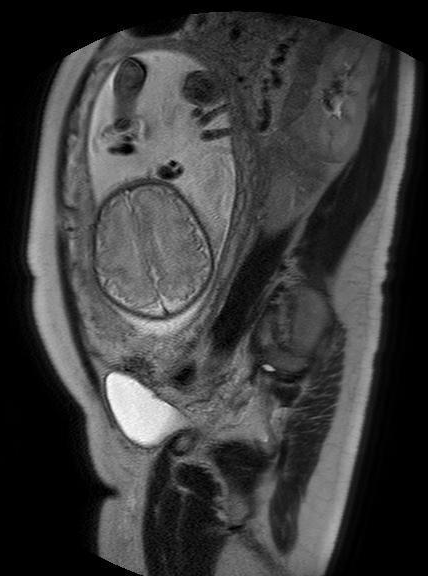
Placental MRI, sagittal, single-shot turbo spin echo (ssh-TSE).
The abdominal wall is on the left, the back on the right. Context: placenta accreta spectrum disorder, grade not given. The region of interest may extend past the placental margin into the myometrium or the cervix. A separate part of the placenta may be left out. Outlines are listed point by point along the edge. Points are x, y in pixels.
The region of interest for placenta accreta is at most about 15% as thick as it is long. It spans about 40% of the picture's height.
Region of interest for placenta accreta: outline (72, 132) (85, 156) (90, 196) (87, 271) (106, 305) (147, 336) (172, 334) (192, 321) (211, 320) (173, 370) (143, 375) (119, 367) (88, 338) (71, 271) (63, 198) (65, 150).